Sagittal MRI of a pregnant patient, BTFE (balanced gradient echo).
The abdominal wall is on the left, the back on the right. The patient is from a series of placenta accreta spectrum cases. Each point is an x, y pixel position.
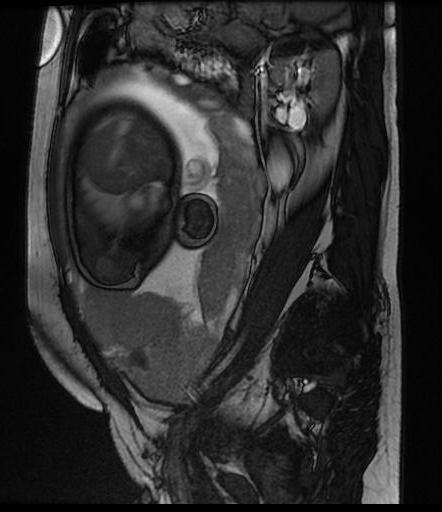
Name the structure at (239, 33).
Maternal bowel.
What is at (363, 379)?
Gluteal muscle.
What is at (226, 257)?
Placenta.
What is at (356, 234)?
Paraspinal muscle.